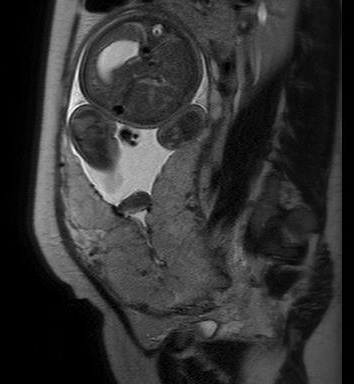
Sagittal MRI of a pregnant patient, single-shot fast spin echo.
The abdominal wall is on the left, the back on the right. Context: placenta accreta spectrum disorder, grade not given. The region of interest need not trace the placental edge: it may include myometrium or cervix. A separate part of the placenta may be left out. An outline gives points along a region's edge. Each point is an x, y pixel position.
Measurements: The region of interest for placenta accreta spans about 45% of the picture's height. It takes up about 12% of the picture's area.
Position of the region of interest for placenta accreta: outline (209, 132) (196, 184) (197, 209) (225, 283) (217, 285) (207, 308) (160, 314) (142, 310) (96, 276) (74, 246) (63, 220) (62, 149) (81, 168) (97, 198) (137, 227) (151, 258) (162, 265) (147, 224) (156, 179) (177, 148).